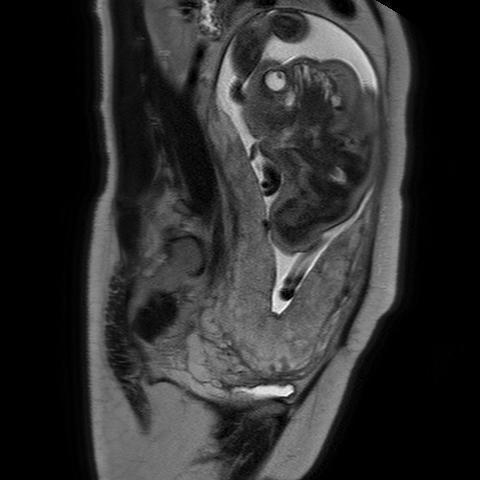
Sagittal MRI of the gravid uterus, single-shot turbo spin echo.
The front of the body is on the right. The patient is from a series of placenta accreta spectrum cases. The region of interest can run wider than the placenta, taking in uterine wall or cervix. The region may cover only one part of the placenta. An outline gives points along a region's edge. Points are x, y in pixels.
{"region of interest for placenta accreta": "outline 213,99 208,104 208,131 230,204 232,233 227,271 213,292 211,308 201,325 206,338 233,351 251,369 291,380 306,374 321,360 336,333 368,250 372,197 357,220 317,261 282,317 271,314 268,289 274,280 275,264 265,233 262,198 238,136"}
The region spans about 60% of the picture's height.